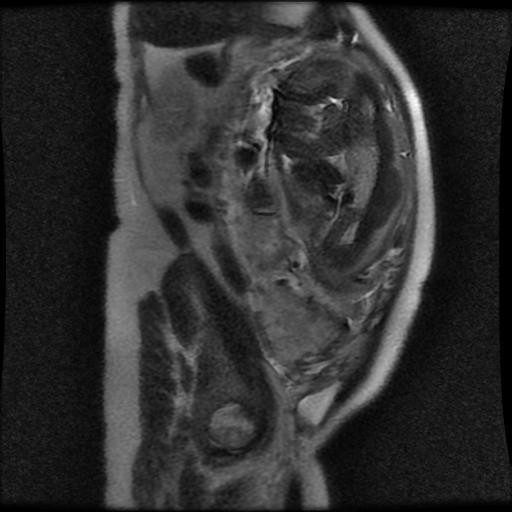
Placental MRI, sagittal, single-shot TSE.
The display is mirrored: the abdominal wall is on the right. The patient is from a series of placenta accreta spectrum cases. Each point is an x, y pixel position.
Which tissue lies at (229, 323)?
Iliopsoas muscle.
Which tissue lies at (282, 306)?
Placenta.
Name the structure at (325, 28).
Maternal bowel.
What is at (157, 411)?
Gluteal muscle.